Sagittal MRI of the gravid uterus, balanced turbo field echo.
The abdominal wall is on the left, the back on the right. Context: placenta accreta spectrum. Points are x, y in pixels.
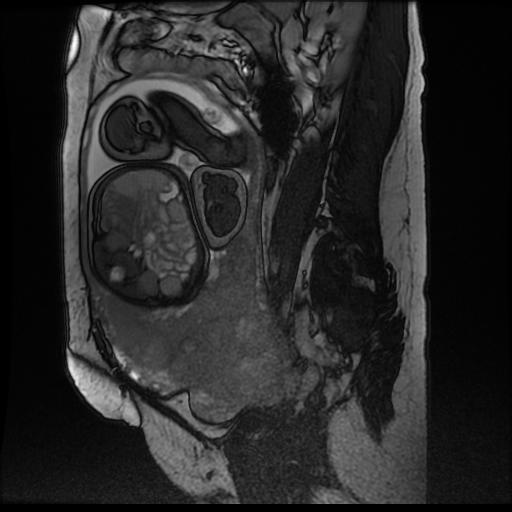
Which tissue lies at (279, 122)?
Maternal bowel.
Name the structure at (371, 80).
Paraspinal muscle.
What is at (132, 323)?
Placenta.
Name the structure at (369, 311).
Gluteal muscle.
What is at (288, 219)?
Iliopsoas muscle.